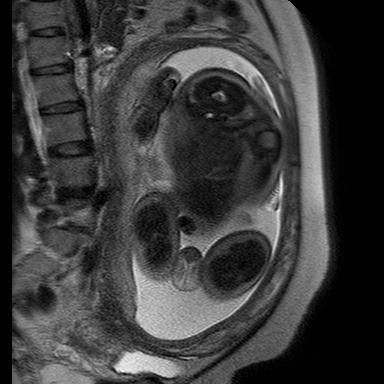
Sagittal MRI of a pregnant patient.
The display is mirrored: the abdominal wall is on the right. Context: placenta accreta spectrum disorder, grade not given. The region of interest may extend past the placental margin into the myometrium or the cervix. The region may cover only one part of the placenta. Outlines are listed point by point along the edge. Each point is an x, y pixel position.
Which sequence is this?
Single-shot TSE.
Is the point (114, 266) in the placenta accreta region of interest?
Yes, it is inside.
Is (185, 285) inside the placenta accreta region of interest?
No, it lies outside the region.
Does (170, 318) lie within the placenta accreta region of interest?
No, it lies outside the region.
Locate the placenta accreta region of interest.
Placenta accreta region of interest: outline (166, 33) (137, 47) (109, 83) (102, 100) (101, 133) (109, 186) (98, 232) (99, 302) (86, 318) (73, 325) (73, 338) (90, 354) (113, 358) (129, 348) (132, 336) (136, 291) (126, 226) (139, 185) (129, 118) (139, 90) (151, 77) (157, 63) (186, 44).